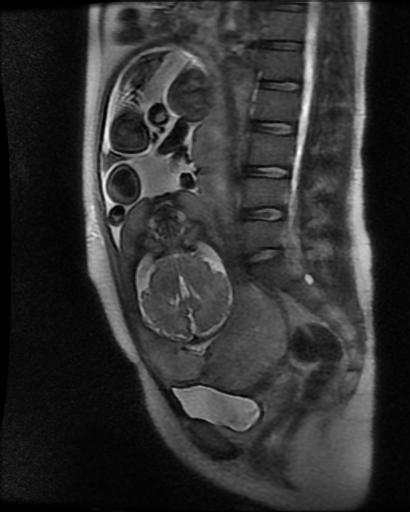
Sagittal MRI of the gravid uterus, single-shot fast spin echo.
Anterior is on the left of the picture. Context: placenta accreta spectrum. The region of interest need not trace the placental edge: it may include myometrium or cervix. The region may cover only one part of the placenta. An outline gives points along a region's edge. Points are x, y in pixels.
Placenta accreta region of interest: outline (212, 63) (224, 69) (229, 97) (235, 243) (245, 273) (278, 302) (285, 326) (284, 362) (294, 377) (290, 402) (233, 391) (200, 377) (179, 380) (157, 372) (136, 326) (160, 341) (200, 353) (225, 334) (234, 317) (238, 297) (234, 267) (195, 167) (194, 135) (218, 101).
- At its thickest the region measures about 20% of its long extent.
- It fills about 6% of the picture.